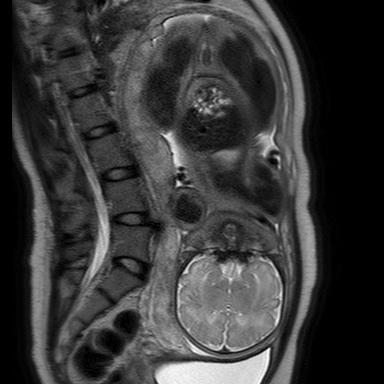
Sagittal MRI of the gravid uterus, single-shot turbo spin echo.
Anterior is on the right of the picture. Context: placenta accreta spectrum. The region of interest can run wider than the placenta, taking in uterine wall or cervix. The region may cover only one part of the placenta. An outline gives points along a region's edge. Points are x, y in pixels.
The region of interest for placenta accreta fills about 5% of the picture. It is at most about 10% as thick as it is long.
Region of interest for placenta accreta: outline (157, 20) (145, 26) (133, 44) (122, 72) (118, 94) (122, 121) (162, 226) (152, 276) (143, 290) (139, 307) (145, 330) (154, 335) (166, 349) (193, 354) (176, 330) (171, 312) (175, 231) (168, 218) (166, 205) (166, 198) (172, 184) (170, 156) (165, 141) (142, 119) (137, 110) (139, 89) (146, 69) (150, 41) (163, 30).